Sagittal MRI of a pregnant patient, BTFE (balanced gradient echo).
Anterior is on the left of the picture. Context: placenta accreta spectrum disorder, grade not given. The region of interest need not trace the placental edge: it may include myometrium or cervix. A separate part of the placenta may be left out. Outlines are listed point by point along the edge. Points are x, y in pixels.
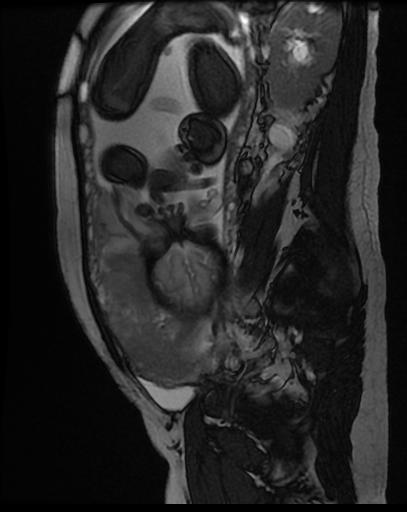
Region of interest for placenta accreta: outline 96,189 133,234 149,290 162,307 181,319 211,320 218,364 197,384 162,387 133,375 100,309 89,267 89,199.
- From top to bottom the region covers roughly 40% of the picture.